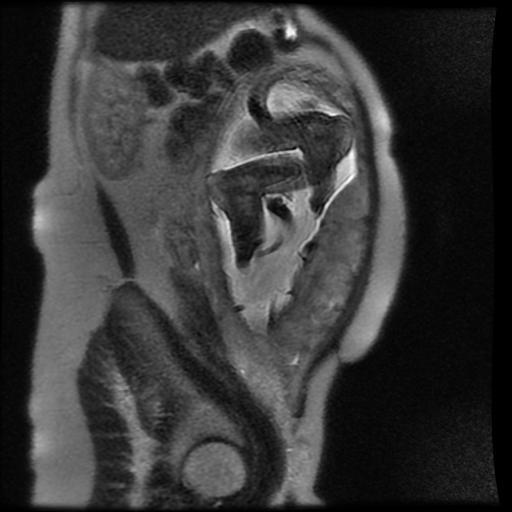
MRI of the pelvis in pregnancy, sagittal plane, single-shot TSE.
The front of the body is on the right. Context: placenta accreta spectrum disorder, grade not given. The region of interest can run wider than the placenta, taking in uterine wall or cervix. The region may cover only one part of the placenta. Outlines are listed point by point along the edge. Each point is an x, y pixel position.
Placenta accreta region of interest: outline (364, 176) (346, 187) (327, 214) (300, 288) (273, 336) (296, 354) (325, 342) (351, 281) (366, 225).
The region takes up about 3% of the picture's area.